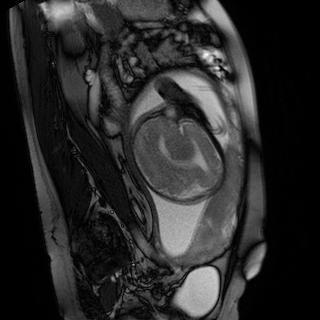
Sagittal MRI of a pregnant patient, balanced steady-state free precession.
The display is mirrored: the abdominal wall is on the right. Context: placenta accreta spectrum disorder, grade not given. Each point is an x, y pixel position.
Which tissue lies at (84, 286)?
Gluteal muscle.
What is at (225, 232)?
Placenta.
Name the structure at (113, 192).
Iliopsoas muscle.
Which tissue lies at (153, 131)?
Fetal brain.
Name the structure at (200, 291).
Maternal bladder.